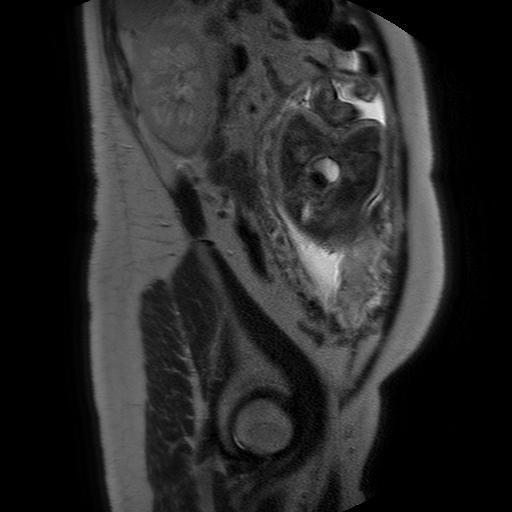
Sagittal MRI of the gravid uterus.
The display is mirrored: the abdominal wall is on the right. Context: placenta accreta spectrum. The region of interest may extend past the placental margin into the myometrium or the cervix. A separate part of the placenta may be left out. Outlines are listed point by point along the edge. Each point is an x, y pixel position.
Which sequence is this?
Single-shot turbo spin echo.
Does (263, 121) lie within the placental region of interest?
No.
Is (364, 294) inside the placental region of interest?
Yes, it is inside.
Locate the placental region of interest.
Placental region of interest: outline 381,199 369,225 343,263 343,285 336,306 324,299 317,279 310,279 300,255 279,224 263,216 271,246 290,281 306,298 312,317 339,334 368,329 380,308 389,271 391,243 387,212.